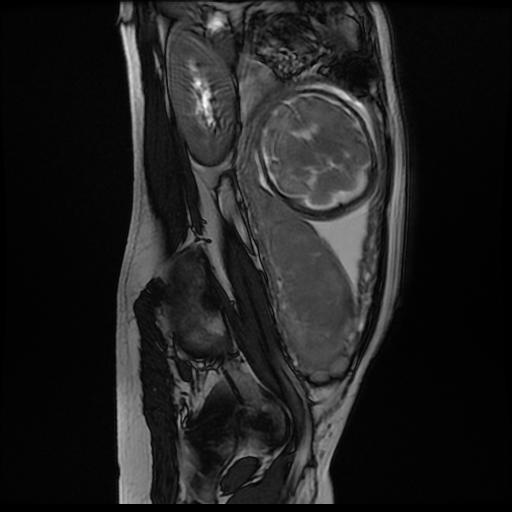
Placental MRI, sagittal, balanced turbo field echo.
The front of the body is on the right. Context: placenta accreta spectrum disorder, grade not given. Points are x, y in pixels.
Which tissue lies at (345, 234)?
Amniotic fluid.
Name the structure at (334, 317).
Placenta.
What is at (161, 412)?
Gluteal muscle.
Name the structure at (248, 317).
Iliopsoas muscle.
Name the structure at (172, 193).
Paraspinal muscle.